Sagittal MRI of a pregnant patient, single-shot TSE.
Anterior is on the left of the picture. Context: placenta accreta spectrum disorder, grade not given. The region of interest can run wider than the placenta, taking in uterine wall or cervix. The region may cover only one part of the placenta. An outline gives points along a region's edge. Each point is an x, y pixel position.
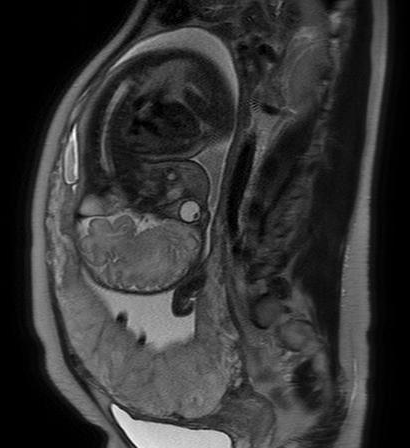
The region of interest for placenta accreta fills about 11% of the picture.
Region of interest for placenta accreta: outline (53, 173) (72, 194) (70, 228) (82, 278) (115, 325) (152, 354) (195, 341) (197, 299) (208, 265) (221, 249) (243, 382) (270, 406) (269, 436) (255, 443) (233, 433) (142, 420) (98, 386) (75, 353) (52, 279) (45, 231).